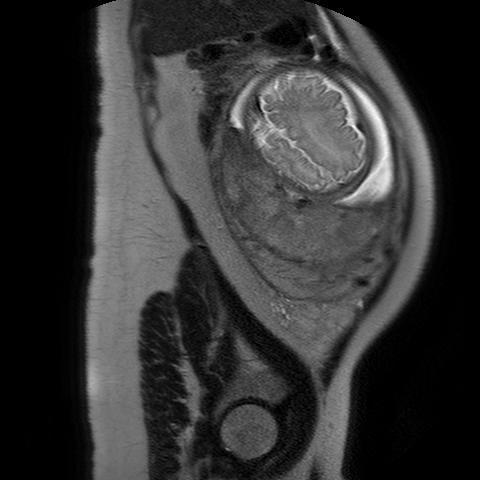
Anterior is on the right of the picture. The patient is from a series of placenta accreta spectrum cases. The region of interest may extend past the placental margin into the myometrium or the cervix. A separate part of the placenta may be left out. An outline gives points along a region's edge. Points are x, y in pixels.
Sagittal MRI of the gravid uterus, single-shot fast spin echo.
Region of interest for placenta accreta: outline (223, 113) (210, 140) (210, 166) (229, 226) (249, 260) (267, 283) (297, 300) (347, 293) (387, 250) (394, 195) (373, 208) (288, 201) (246, 157).
- At its thickest the region measures about 45% of its long extent.
- From top to bottom the region covers roughly 40% of the picture.